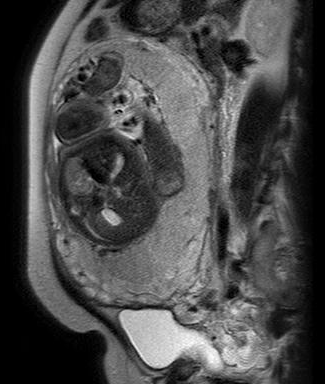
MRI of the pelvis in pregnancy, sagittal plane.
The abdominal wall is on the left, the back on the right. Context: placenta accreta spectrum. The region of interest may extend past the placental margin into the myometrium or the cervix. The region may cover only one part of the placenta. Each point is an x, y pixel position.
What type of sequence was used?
Single-shot turbo spin echo.
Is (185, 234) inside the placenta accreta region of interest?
Yes, it is inside.
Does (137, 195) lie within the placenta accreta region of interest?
No, it is outside.
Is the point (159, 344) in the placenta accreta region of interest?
No, it lies outside the region.